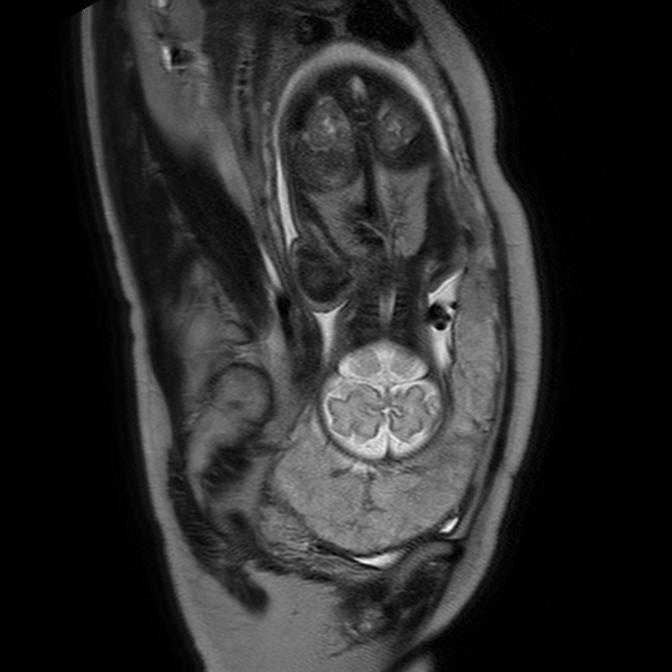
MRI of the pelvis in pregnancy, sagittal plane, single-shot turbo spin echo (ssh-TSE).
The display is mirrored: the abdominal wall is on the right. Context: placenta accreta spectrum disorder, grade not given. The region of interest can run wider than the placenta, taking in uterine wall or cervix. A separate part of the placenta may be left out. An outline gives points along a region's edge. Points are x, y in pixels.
- The region of interest for placenta accreta spans about 45% of the picture's height.
Position of the region of interest for placenta accreta: outline (471, 246) (458, 273) (448, 427) (431, 454) (394, 475) (352, 474) (318, 445) (306, 408) (263, 478) (272, 540) (348, 554) (403, 549) (453, 512) (486, 444) (501, 378) (495, 290).